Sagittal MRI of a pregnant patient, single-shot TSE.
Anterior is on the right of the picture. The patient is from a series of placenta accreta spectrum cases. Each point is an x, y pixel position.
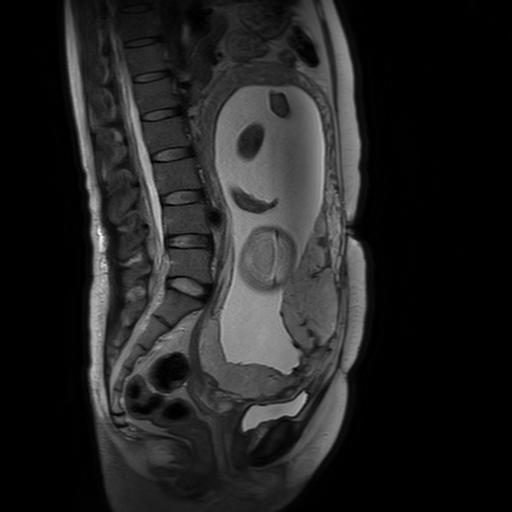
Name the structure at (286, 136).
Amniotic fluid.
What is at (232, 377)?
Cervix.
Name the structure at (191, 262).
Maternal vertebral body.
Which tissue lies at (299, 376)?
Placenta.
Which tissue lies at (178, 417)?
Rectum or sigmoid colon.